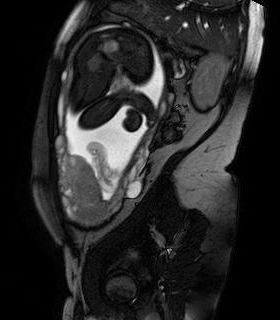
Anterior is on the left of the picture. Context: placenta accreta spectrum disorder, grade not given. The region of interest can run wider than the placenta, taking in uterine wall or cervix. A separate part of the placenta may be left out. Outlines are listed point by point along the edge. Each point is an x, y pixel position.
Sagittal MRI of the gravid uterus.
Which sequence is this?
BTFE (balanced gradient echo).
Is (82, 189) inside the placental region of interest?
Yes, it is inside.
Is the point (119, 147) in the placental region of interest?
No, it is outside.
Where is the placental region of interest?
Placental region of interest: outline 72,156 85,160 98,183 101,200 110,202 125,177 121,204 101,225 91,227 69,219 60,204 55,183 61,160.